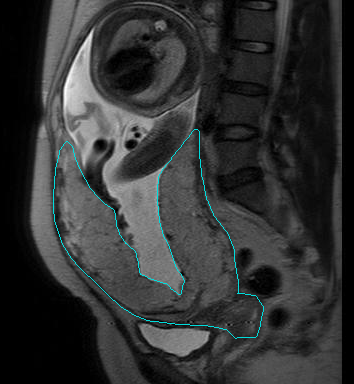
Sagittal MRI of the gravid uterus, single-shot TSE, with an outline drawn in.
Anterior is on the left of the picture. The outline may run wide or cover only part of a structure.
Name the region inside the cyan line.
The placental region of interest. It takes up about 13% of the picture's area.